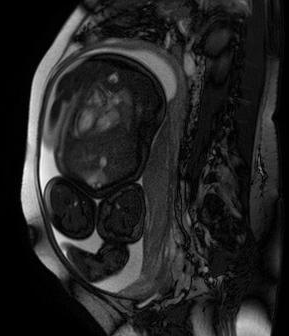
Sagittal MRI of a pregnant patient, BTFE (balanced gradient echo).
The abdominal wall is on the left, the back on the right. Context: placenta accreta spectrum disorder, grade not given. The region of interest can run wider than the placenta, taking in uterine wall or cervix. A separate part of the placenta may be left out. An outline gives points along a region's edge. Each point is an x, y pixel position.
- From top to bottom the placenta accreta region of interest covers roughly 60% of the picture.
- At its thickest the region measures about 15% of its long extent.
Position of the placenta accreta region of interest: outline (177, 100) (188, 105) (168, 233) (168, 263) (154, 293) (135, 300) (119, 294) (141, 276) (147, 219) (145, 183) (159, 130) (169, 105).